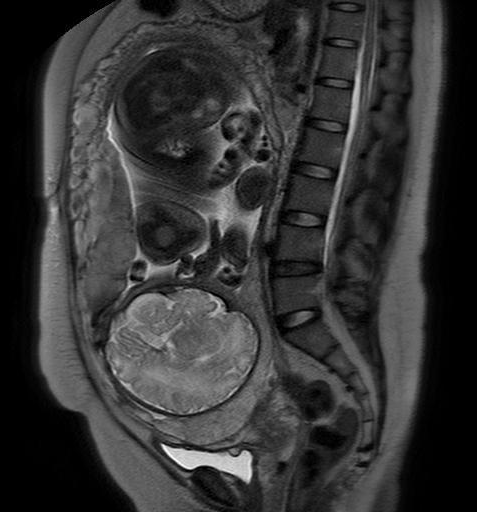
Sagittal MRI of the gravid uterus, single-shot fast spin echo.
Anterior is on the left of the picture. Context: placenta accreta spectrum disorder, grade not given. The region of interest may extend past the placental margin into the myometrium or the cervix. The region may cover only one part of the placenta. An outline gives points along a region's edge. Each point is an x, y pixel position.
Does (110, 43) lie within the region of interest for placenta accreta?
No.
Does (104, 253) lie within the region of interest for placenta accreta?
Yes, it is inside.
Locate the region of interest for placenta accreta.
Region of interest for placenta accreta: outline 110,148 127,188 132,238 122,281 113,298 101,306 94,322 96,341 116,389 130,403 150,415 182,420 210,416 231,403 255,370 261,345 243,294 255,249 277,377 296,407 294,441 263,449 252,444 195,447 168,439 129,413 104,383 84,327 76,275 95,177.